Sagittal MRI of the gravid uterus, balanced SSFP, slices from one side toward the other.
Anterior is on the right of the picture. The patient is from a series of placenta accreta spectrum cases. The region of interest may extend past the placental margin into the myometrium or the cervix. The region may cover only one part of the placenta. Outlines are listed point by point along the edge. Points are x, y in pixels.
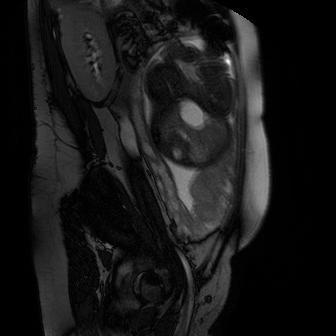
Image 1: placenta accreta region of interest, outline (234, 141) (216, 164) (206, 168) (192, 182) (191, 212) (178, 206) (175, 200) (165, 199) (175, 229) (190, 240) (205, 237) (220, 222) (229, 203) (236, 168).
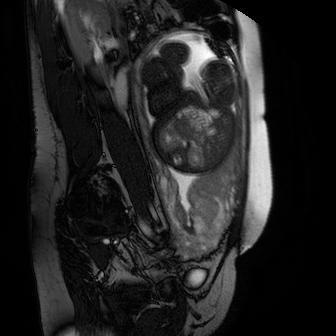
Image 2: region of interest, outline (238, 122) (237, 137) (224, 166) (200, 176) (192, 186) (191, 196) (195, 205) (190, 225) (185, 222) (185, 210) (176, 180) (168, 171) (152, 167) (161, 205) (170, 221) (179, 255) (190, 258) (209, 253) (219, 246) (231, 223) (241, 167).
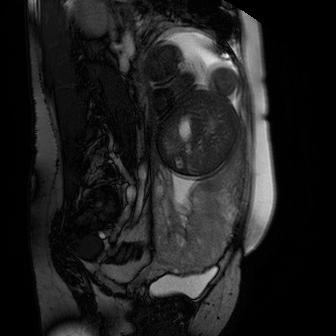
Image 3: region of interest, outline (247, 137) (224, 169) (195, 189) (189, 218) (179, 224) (170, 211) (169, 176) (161, 165) (156, 166) (151, 239) (160, 266) (168, 272) (202, 272) (223, 255) (249, 196) (251, 150).
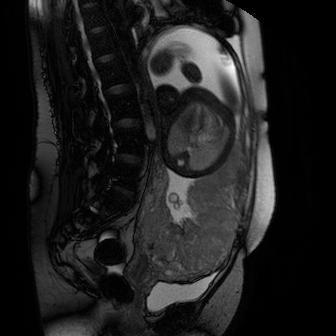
Image 4: region of interest, outline (252, 123) (244, 124) (220, 168) (190, 189) (196, 220) (185, 220) (180, 227) (169, 218) (165, 168) (153, 148) (135, 219) (135, 255) (126, 265) (127, 276) (140, 290) (147, 290) (158, 280) (195, 281) (219, 269) (227, 258) (237, 238) (249, 185).
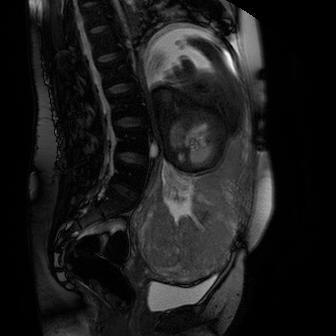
Image 5: region of interest, outline (243, 129) (232, 142) (224, 164) (196, 180) (195, 210) (209, 226) (202, 232) (185, 218) (176, 227) (163, 204) (155, 162) (152, 179) (129, 222) (132, 242) (126, 269) (141, 284) (148, 280) (190, 282) (224, 267) (244, 223) (251, 189) (249, 136).
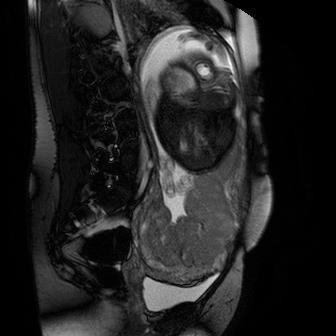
Image 6: region of interest, outline (240, 118) (228, 159) (217, 170) (196, 179) (188, 197) (195, 216) (191, 221) (178, 220) (171, 226) (153, 166) (135, 208) (134, 254) (125, 268) (127, 275) (135, 280) (147, 275) (161, 282) (189, 285) (223, 268) (239, 237) (244, 170).
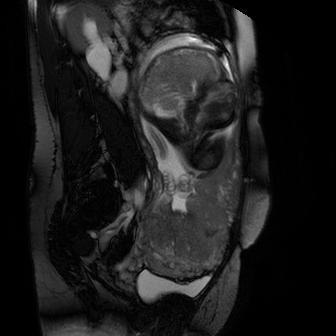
Image 7: region of interest, outline (236, 125) (220, 165) (189, 195) (187, 214) (172, 210) (171, 199) (154, 174) (152, 194) (136, 224) (134, 252) (151, 274) (185, 284) (212, 270) (224, 253) (239, 198).
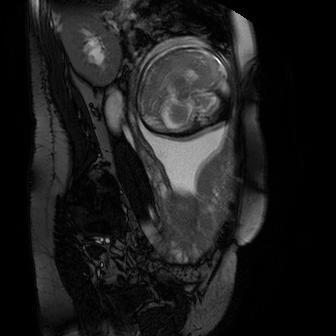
Image 8: region of interest, outline (236, 134) (212, 154) (203, 167) (196, 193) (188, 197) (164, 189) (149, 168) (160, 213) (160, 250) (171, 262) (204, 255) (225, 228) (235, 191).
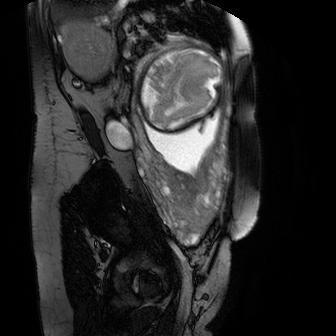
Image 9: region of interest, outline (224, 126) (195, 175) (175, 167) (153, 147) (139, 143) (137, 165) (156, 212) (188, 245) (197, 239) (223, 199) (229, 178).